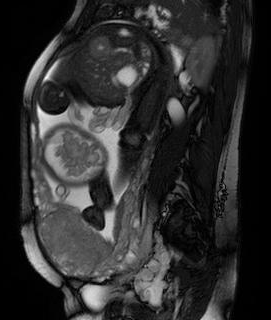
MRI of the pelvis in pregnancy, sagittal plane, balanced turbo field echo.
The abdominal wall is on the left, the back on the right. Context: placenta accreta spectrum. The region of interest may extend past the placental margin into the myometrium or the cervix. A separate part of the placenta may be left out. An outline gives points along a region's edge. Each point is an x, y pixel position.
- The placenta accreta region of interest spans about 25% of the picture's height.
- It fills about 4% of the picture.
Placenta accreta region of interest: outline (64, 206) (76, 209) (84, 225) (114, 247) (110, 268) (102, 276) (68, 277) (49, 259) (38, 232) (40, 221).